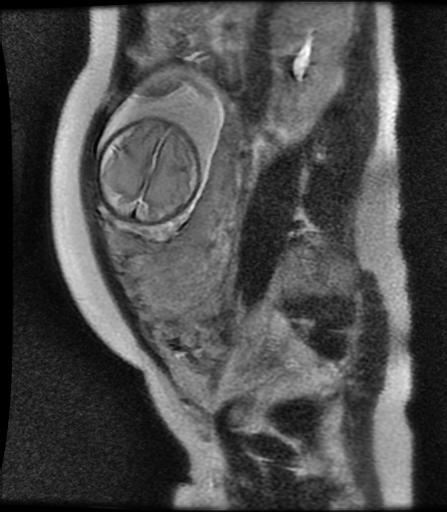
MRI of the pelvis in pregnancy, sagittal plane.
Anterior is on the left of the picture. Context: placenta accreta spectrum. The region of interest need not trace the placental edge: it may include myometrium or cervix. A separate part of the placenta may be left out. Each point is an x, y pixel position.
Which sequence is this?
Single-shot turbo spin echo (ssh-TSE).
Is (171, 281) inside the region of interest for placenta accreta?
Yes.
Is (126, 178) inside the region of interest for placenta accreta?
No, it is outside.